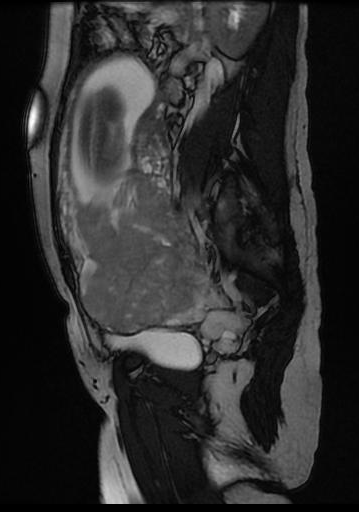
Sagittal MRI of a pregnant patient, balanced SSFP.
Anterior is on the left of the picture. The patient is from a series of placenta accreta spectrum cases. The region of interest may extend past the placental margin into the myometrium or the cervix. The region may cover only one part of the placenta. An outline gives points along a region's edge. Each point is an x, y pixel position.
Position of the placental region of interest: outline 136,169 184,218 197,266 240,315 236,324 213,335 195,326 123,335 89,317 58,208 64,196 98,207.
Measurements: The region takes up about 10% of the picture's area.